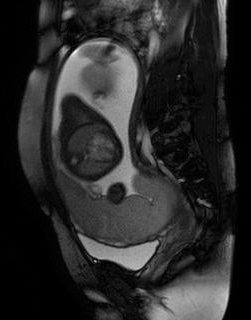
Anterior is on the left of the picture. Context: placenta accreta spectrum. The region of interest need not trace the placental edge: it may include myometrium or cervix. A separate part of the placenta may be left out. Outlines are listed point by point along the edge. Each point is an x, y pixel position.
MRI of the pelvis in pregnancy, sagittal plane, balanced steady-state free precession.
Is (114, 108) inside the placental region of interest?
No, it is outside.
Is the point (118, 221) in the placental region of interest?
Yes.
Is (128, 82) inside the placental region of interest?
No, it lies outside the region.
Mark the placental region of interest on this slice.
Placental region of interest: outline 148,164 177,185 195,220 191,239 184,243 157,239 114,246 77,231 56,186 59,172 93,198 112,205 129,198 152,203 150,196 135,190 132,179.